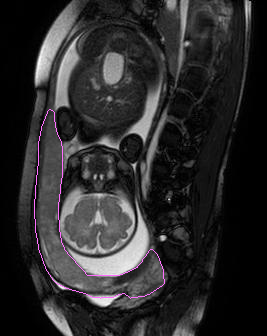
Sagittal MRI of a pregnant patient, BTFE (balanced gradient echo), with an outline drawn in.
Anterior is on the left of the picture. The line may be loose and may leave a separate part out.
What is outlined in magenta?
The placental region of interest. At its thickest the region measures about 15% of its long extent. It takes up about 6% of the picture's area.